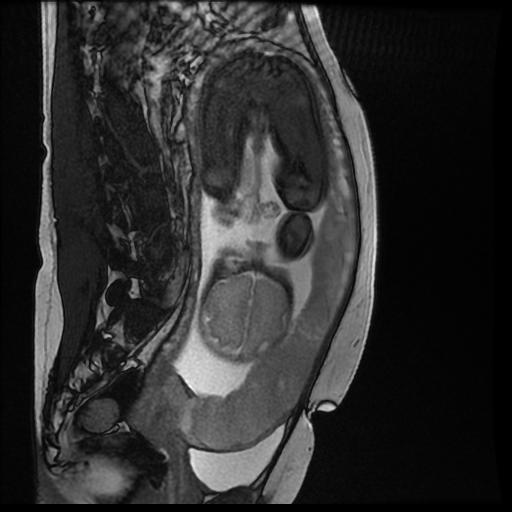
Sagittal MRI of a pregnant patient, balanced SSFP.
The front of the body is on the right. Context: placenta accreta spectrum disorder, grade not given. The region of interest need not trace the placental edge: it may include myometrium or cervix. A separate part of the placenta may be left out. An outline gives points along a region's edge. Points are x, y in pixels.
From top to bottom the region of interest for placenta accreta covers roughly 45% of the picture.
{"region of interest for placenta accreta": "outline 335,207 326,209 320,225 312,294 302,315 255,362 242,388 227,397 202,396 153,357 131,427 160,446 173,431 197,448 230,450 257,441 288,415 353,280 358,220 355,212"}